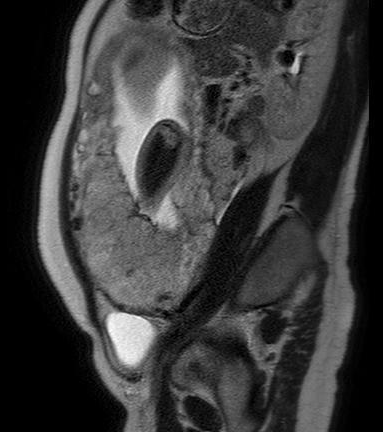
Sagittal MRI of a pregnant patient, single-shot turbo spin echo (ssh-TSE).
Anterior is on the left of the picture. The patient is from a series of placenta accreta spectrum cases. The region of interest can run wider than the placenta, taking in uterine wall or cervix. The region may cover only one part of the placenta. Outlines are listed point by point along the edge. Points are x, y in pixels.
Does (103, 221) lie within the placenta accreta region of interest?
Yes, it is inside.
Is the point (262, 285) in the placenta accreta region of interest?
No.
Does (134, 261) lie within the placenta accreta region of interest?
Yes, it lies within the region.
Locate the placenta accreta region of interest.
Placenta accreta region of interest: outline (101, 135) (135, 213) (173, 233) (212, 220) (189, 292) (159, 313) (128, 312) (110, 301) (93, 281) (78, 246) (68, 205) (71, 177).